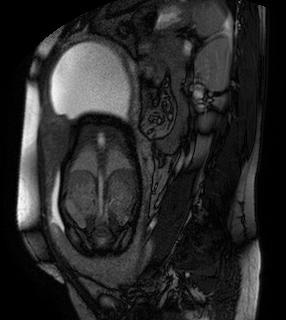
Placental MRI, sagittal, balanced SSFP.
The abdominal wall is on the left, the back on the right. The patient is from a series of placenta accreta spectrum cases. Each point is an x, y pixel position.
Position of the fetal trunk: (87, 161) and (100, 207).
Position of the iliopsoas muscle: (176, 202) and (154, 268).
Position of the gluteal muscle: (226, 257).
Position of the placenta: (109, 278).